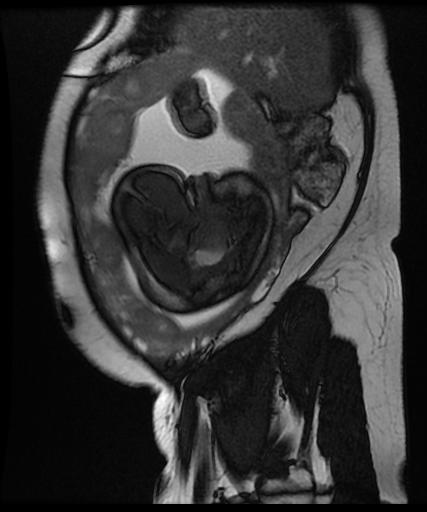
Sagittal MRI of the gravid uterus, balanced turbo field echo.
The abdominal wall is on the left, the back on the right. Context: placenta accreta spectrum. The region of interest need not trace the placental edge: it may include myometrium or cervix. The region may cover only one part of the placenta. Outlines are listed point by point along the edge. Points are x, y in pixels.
- The placenta accreta region of interest spans about 60% of the picture's height.
- At its thickest the region measures about 20% of its long extent.
Position of the placenta accreta region of interest: outline 170,49 191,53 204,66 135,109 126,157 107,173 92,202 119,244 118,267 134,300 176,328 178,352 162,356 129,341 104,309 77,236 68,171 73,128 87,93 111,74.